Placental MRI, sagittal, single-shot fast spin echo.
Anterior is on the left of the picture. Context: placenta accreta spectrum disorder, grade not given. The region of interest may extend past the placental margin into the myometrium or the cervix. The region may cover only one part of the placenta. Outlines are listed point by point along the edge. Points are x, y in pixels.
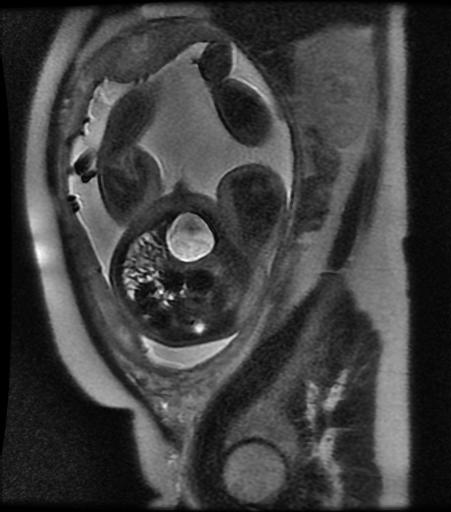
Measurements: The placenta accreta region of interest fills about 4% of the picture. It is at most about 15% as thick as it is long.
Placenta accreta region of interest: outline 171,20 202,20 226,31 227,39 199,39 137,77 98,82 62,151 68,205 141,357 122,351 101,328 71,261 59,194 55,126 63,91 92,55 122,32.